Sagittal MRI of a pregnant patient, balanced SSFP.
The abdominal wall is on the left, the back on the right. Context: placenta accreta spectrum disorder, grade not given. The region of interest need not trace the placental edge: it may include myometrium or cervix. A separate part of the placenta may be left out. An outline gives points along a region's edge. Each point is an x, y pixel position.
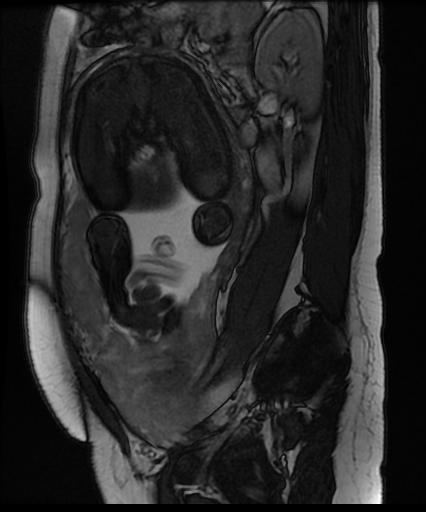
Placenta accreta region of interest: outline (76, 200) (83, 211) (97, 289) (119, 326) (158, 343) (173, 336) (190, 301) (212, 272) (213, 342) (163, 439) (138, 431) (123, 418) (72, 335) (64, 298) (62, 246) (64, 225).
Measurements: The region fills about 7% of the picture. From top to bottom the region covers roughly 45% of the picture.